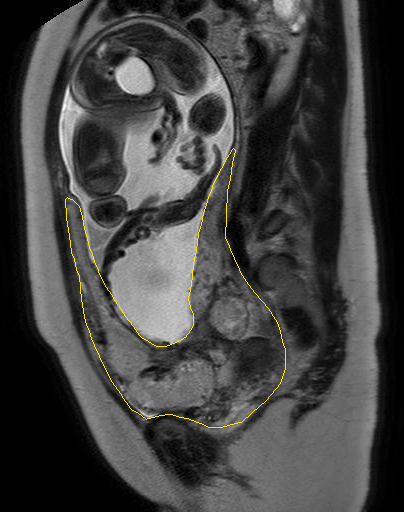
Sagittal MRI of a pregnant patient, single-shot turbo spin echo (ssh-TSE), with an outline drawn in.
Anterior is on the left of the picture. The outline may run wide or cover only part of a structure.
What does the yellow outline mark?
The region of interest for placenta accreta. It fills about 11% of the picture. It spans about 55% of the picture's height.